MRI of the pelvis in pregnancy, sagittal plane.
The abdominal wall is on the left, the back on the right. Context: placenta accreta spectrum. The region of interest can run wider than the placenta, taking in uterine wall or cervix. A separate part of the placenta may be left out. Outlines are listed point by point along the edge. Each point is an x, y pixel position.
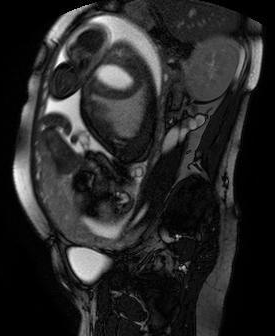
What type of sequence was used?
Balanced turbo field echo.
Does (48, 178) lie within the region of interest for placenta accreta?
Yes.
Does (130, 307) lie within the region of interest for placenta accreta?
No.
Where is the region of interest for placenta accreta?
Region of interest for placenta accreta: outline (38, 138) (43, 141) (54, 167) (69, 182) (71, 201) (76, 215) (87, 229) (98, 238) (112, 239) (114, 241) (113, 246) (100, 247) (73, 243) (57, 228) (38, 190) (34, 160).